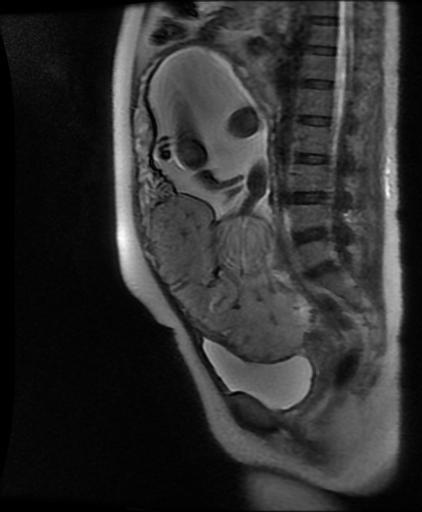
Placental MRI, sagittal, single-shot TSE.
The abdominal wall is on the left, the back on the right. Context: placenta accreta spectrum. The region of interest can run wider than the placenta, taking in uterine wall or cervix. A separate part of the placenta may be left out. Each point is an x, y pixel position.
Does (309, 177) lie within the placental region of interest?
No, it lies outside the region.
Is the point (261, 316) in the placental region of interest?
Yes, it is inside.
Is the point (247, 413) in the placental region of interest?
No, it is outside.